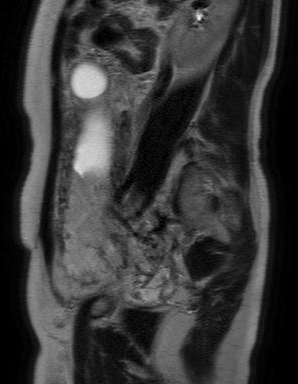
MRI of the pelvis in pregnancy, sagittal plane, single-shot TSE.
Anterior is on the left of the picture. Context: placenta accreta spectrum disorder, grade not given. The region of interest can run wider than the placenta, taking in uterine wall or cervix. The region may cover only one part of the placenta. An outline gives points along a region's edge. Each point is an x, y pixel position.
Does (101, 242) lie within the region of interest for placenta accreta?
Yes, it lies within the region.
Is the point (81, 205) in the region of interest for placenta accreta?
Yes, it lies within the region.
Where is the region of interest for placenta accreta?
Region of interest for placenta accreta: outline 65,169 82,176 87,170 104,172 105,215 126,232 119,274 83,283 65,274 56,226 58,171.